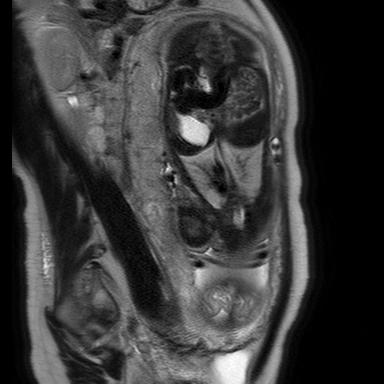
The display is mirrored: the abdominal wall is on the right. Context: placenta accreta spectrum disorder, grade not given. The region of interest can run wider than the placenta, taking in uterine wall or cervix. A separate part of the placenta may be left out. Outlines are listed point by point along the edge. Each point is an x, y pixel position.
Sagittal MRI of a pregnant patient, single-shot TSE.
The placenta accreta region of interest is at most about 15% as thick as it is long.
Placenta accreta region of interest: outline (200, 7) (161, 12) (129, 42) (126, 57) (127, 184) (137, 219) (175, 295) (183, 327) (189, 319) (195, 278) (170, 223) (160, 126) (160, 41) (185, 17) (213, 14).